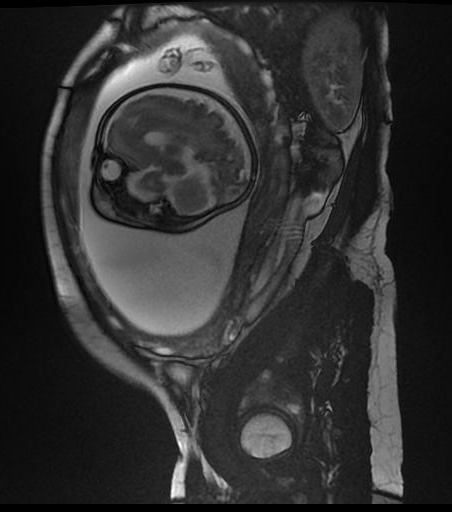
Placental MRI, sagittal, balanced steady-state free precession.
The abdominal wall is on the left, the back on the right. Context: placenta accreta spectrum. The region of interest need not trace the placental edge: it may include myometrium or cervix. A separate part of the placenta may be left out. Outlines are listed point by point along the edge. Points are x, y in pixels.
At its thickest the placental region of interest measures about 10% of its long extent. It fills about 5% of the picture.
Placental region of interest: outline 197,17 215,19 248,44 271,71 289,124 288,192 282,220 270,240 233,341 206,356 175,357 131,341 130,326 143,335 177,336 199,331 220,311 260,183 263,156 258,126 232,89 217,54 196,28.